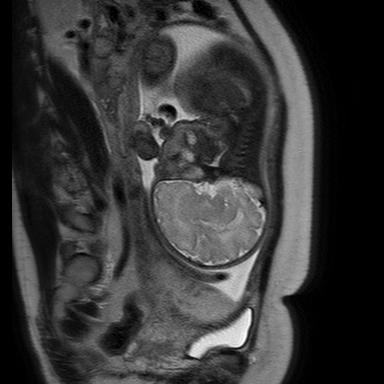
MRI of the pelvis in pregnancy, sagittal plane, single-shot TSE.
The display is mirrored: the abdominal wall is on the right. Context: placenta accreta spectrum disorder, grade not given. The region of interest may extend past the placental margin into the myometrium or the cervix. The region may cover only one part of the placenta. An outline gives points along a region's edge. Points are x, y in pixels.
The placental region of interest takes up about 4% of the picture's area. It is at most about 35% as thick as it is long.
Position of the placental region of interest: outline 129,180 134,240 147,283 149,329 172,346 229,322 240,311 237,299 196,282 161,255.